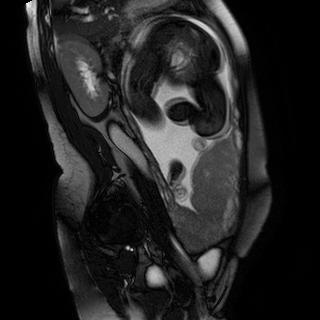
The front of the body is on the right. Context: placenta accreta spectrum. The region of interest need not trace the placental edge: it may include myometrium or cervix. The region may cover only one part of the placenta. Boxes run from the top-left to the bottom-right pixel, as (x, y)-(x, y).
Placental MRI, sagittal, BTFE (balanced gradient echo).
Position of the placenta accreta region of interest: box (170, 137)-(241, 255).
- At its thickest the region measures about 40% of its long extent.